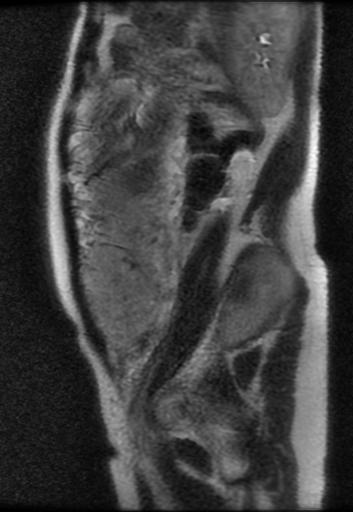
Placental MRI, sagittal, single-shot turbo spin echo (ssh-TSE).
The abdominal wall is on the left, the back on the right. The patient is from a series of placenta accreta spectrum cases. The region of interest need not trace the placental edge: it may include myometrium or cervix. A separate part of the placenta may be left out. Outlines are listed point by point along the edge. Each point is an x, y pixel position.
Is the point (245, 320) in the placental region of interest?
No.
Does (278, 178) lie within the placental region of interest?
No.
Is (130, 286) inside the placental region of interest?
Yes.
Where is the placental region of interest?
Placental region of interest: outline (162, 169) (174, 187) (173, 299) (157, 330) (141, 345) (127, 347) (108, 340) (88, 302) (77, 185) (106, 175) (134, 196) (151, 190).